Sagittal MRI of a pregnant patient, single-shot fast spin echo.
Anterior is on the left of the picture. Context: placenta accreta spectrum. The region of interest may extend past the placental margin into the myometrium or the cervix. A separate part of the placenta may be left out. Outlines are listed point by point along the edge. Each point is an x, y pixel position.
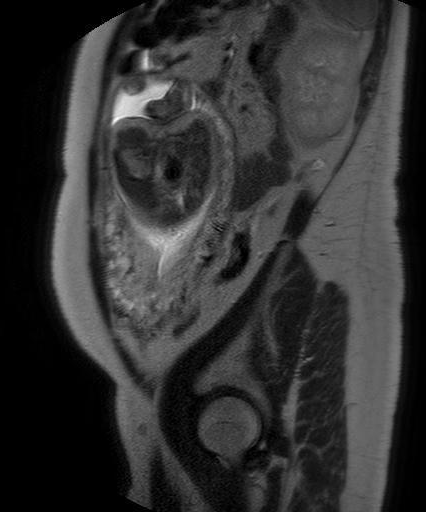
Measurements: The placenta accreta region of interest fills about 4% of the picture.
Placenta accreta region of interest: outline 231,176 226,217 199,287 177,316 155,332 139,334 124,318 112,313 103,257 114,225 123,214 158,251 159,279 163,280 191,248.